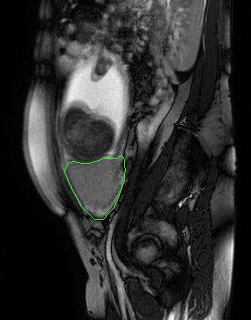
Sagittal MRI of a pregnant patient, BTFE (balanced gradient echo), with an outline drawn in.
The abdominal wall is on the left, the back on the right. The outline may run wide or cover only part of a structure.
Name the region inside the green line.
The placenta accreta region of interest. At its thickest the region measures about 65% of its long extent.